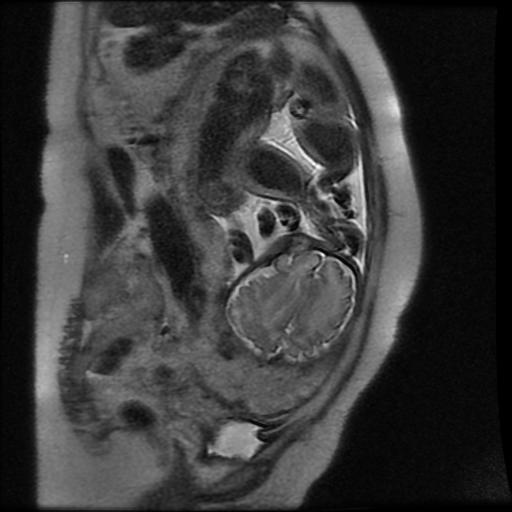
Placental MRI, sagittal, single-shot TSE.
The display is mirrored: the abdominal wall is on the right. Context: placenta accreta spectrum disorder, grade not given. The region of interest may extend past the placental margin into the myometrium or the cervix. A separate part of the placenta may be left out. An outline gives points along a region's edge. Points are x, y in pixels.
The placenta accreta region of interest takes up about 6% of the picture's area.
Position of the placenta accreta region of interest: outline (223, 50) (200, 67) (168, 117) (169, 192) (193, 248) (204, 298) (186, 344) (192, 369) (221, 402) (254, 417) (271, 417) (318, 391) (340, 360) (350, 333) (317, 361) (293, 365) (255, 359) (240, 351) (226, 331) (222, 302) (228, 252) (217, 226) (202, 213) (194, 182) (203, 110).